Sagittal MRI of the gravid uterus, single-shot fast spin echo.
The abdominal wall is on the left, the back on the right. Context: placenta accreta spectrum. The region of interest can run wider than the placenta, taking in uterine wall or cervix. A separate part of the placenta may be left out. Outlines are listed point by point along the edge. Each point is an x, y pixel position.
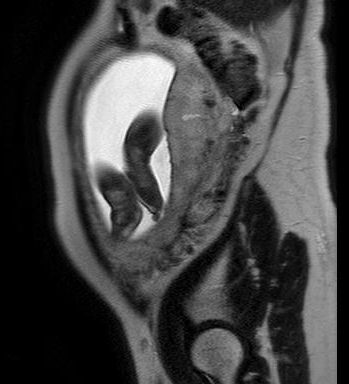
- The placenta accreta region of interest fills about 10% of the picture.
- It spans about 55% of the picture's height.
Position of the placenta accreta region of interest: outline 187,60 197,60 241,121 239,163 216,226 193,254 166,273 125,274 107,255 113,248 134,246 147,238 168,211 173,176 166,117 178,65.